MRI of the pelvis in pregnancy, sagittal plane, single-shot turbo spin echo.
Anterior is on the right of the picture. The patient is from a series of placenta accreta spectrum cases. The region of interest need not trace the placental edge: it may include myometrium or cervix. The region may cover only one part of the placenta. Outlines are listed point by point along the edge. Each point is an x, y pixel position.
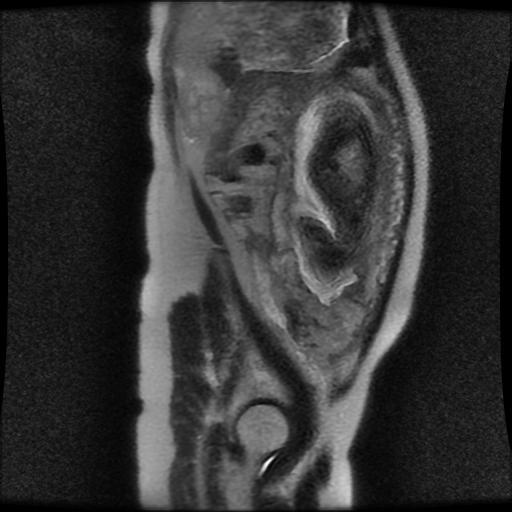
The placental region of interest takes up about 2% of the picture's area. From top to bottom the region covers roughly 25% of the picture.
{"placental region of interest": "outline 282,236 275,241 277,263 300,306 307,344 313,357 328,360 348,347 367,318 376,265 367,275 353,280 341,297 321,304 306,286"}